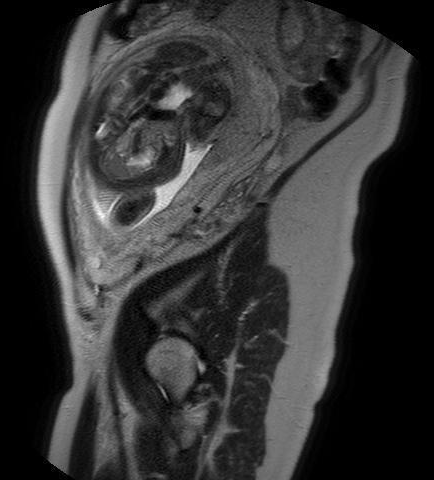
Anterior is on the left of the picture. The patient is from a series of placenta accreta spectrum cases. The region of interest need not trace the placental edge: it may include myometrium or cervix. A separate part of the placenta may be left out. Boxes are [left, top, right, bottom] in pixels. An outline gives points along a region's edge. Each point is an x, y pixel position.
Sagittal MRI of a pregnant patient, single-shot fast spin echo, slices from one side toward the other.
Image 1: placental region of interest, outline 226,32 267,72 275,102 272,140 257,169 240,182 190,183 229,124 238,92 224,55 210,43 211,35.
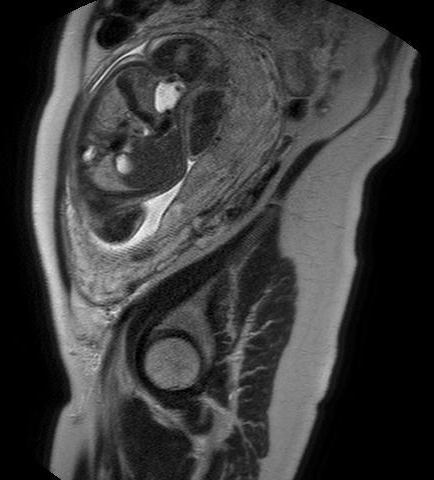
Image 2: region of interest, outline 180,17 230,21 260,38 276,63 281,106 277,140 268,159 201,231 176,251 158,236 162,221 192,169 226,128 232,97 232,65 226,51 197,32 169,29.
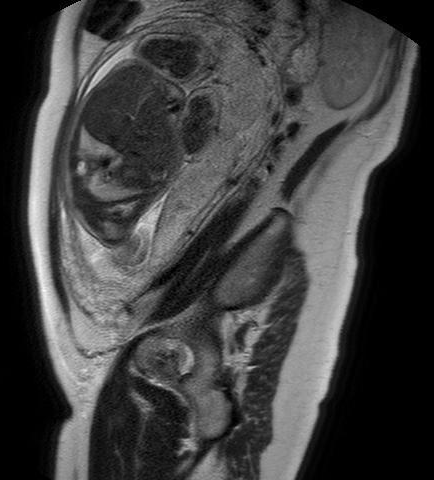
Image 3: region of interest, outline 194,11 215,14 260,41 279,69 282,115 251,174 147,287 153,239 172,189 189,161 224,128 215,42 156,24 173,12.
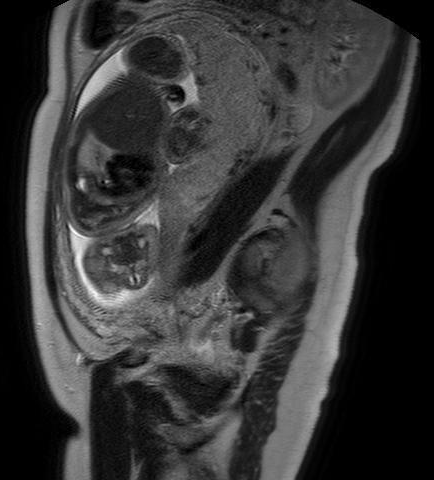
Image 4: region of interest, outline 186,9 206,9 230,21 250,43 268,69 273,109 258,150 214,199 182,252 174,280 166,284 161,275 165,185 198,153 208,128 190,44 175,32 145,27 154,16.
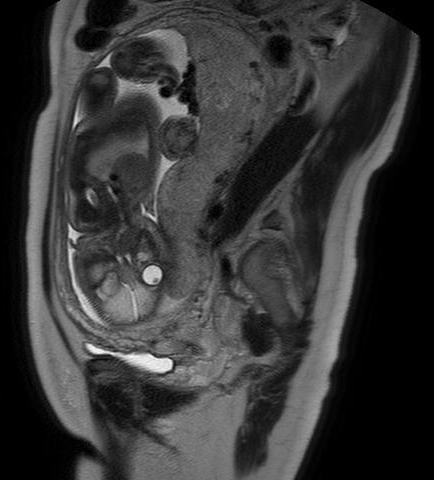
Image 5: region of interest, outline 183,8 214,11 244,29 263,55 273,89 254,143 203,215 207,290 197,311 176,327 165,318 175,260 159,197 165,174 202,130 190,44 183,31 164,22 169,12.
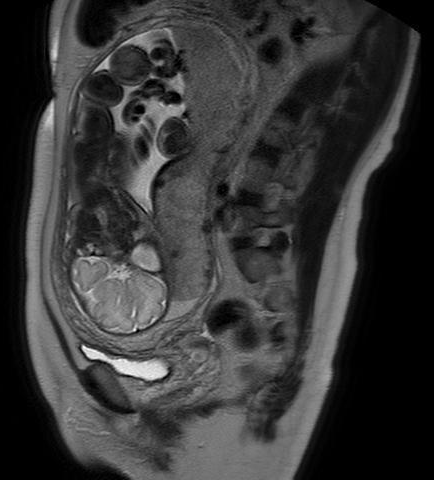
Image 6: region of interest, outline 176,6 238,27 251,46 260,82 215,171 205,287 194,310 168,321 175,278 153,190 162,171 192,145 187,69 170,24.
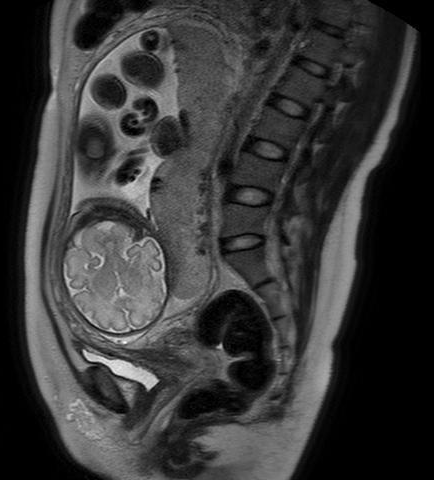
Image 7: region of interest, outline 180,9 213,19 244,49 242,78 211,158 214,285 199,307 167,319 175,272 152,191 162,166 190,147 180,63 168,27 168,10.
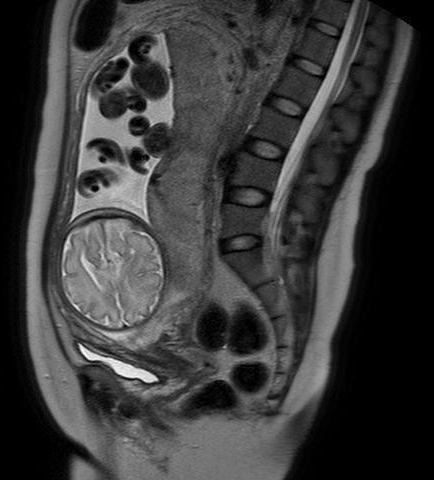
Image 8: region of interest, outline 182,5 226,26 239,45 243,70 210,190 211,278 202,298 193,301 172,298 167,241 153,221 148,196 169,147 176,109 166,17.
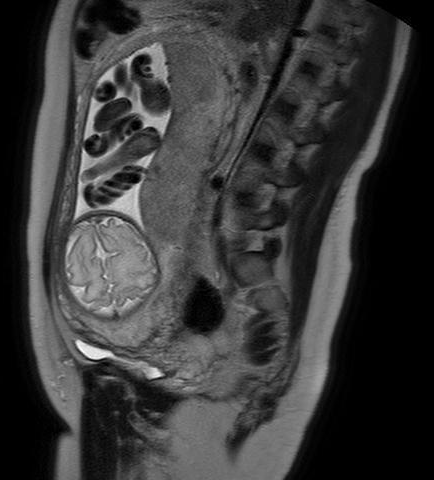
Image 9: region of interest, outline 173,17 198,21 222,36 239,89 234,128 210,176 180,278 146,224 141,199 172,106 162,37.
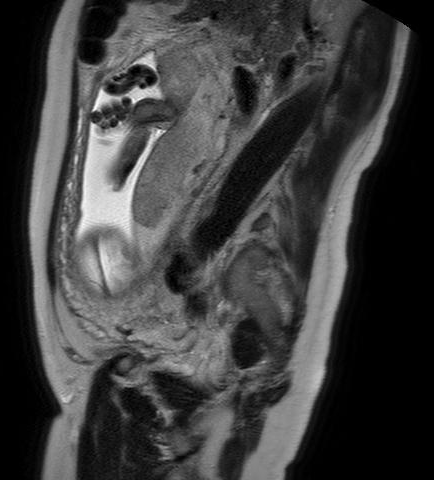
Image 10: region of interest, outline 165,29 210,30 225,45 229,105 223,148 209,180 150,269 134,205 150,156 179,116 163,88 154,51.
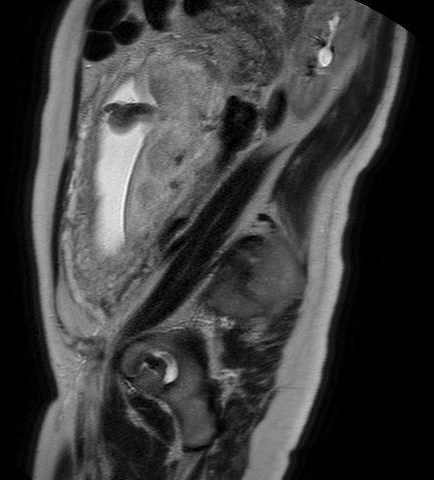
Image 11: region of interest, box [125, 44, 223, 251].